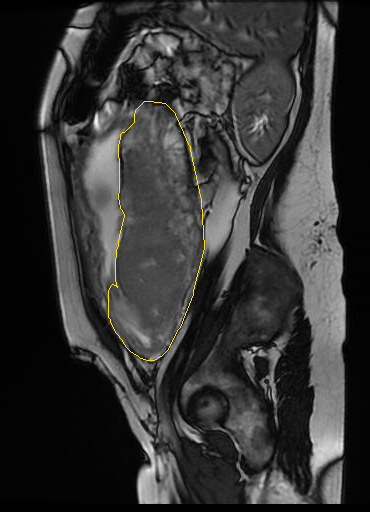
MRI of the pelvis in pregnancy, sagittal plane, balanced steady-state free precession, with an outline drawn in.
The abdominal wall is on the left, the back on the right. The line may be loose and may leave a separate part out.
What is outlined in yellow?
The placenta accreta region of interest. It fills about 9% of the picture.